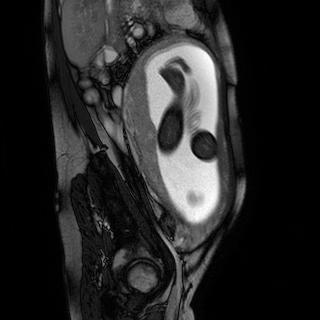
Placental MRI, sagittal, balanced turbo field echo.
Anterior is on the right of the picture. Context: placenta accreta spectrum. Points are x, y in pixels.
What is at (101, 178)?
Hip bone.
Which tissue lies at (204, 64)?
Amniotic fluid.
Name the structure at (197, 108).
Umbilical cord.
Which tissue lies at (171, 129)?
Fetal limb.
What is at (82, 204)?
Gluteal muscle.